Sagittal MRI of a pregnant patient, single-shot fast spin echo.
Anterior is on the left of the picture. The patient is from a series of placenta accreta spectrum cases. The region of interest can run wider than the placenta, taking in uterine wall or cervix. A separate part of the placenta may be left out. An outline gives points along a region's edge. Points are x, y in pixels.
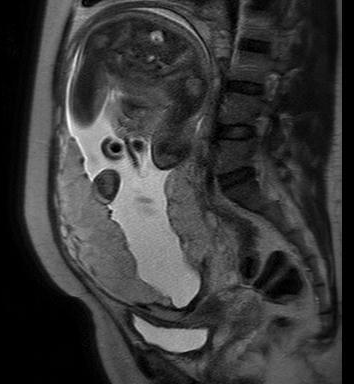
From top to bottom the placenta accreta region of interest covers roughly 50% of the picture.
{"placenta accreta region of interest": "outline 70,137 92,196 120,225 121,247 132,258 136,279 169,300 174,310 192,303 202,289 202,275 187,260 169,217 166,179 205,150 202,190 231,245 238,281 260,300 256,319 240,327 228,327 212,316 162,320 107,296 69,256 56,220 57,174"}